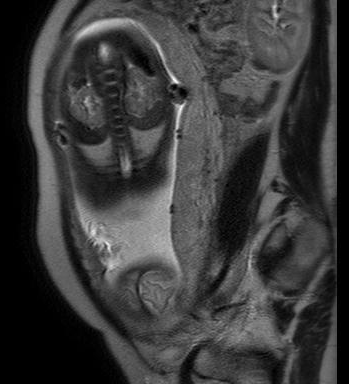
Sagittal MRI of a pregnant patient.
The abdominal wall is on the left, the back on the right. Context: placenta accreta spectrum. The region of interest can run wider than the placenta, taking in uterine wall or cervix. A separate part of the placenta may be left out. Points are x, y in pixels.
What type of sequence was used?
Single-shot fast spin echo.
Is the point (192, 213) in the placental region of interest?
Yes, it is inside.
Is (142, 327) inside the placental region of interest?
No.